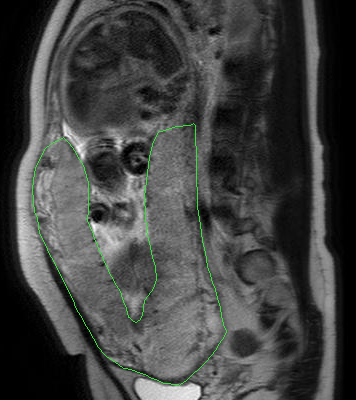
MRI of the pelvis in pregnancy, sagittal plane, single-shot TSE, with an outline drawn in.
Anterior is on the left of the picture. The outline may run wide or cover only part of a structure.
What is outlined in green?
The placenta accreta region of interest. It spans about 65% of the picture's height.